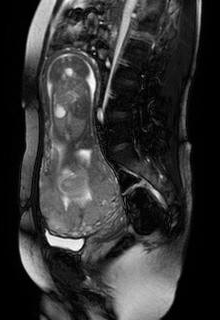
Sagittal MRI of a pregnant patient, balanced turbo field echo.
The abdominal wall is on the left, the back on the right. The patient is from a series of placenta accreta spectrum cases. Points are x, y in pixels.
Placenta: (57, 223).
Subcutaneous fat: (150, 266).